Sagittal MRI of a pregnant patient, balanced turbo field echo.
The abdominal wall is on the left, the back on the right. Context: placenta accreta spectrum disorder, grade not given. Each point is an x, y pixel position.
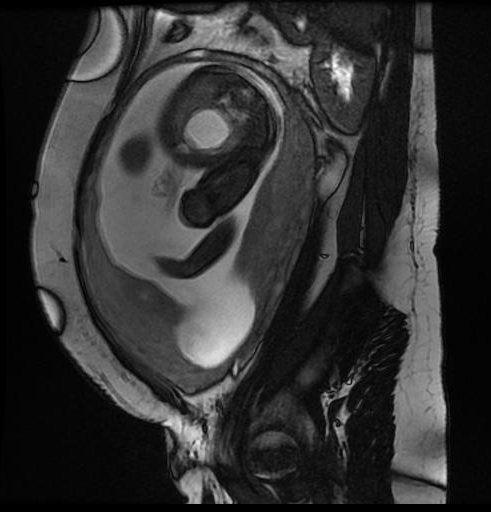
Umbilical cord: (135, 154).
Placenta: (159, 305).
Iliopsoas muscle: (301, 336).
Gluteal muscle: (378, 375) and (370, 430).